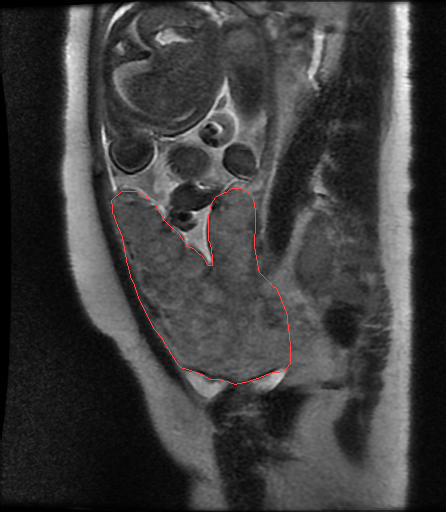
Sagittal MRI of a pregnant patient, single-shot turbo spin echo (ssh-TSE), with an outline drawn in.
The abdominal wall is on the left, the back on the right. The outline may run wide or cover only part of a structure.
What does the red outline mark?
The placental region of interest. At its thickest the region measures about 45% of its long extent.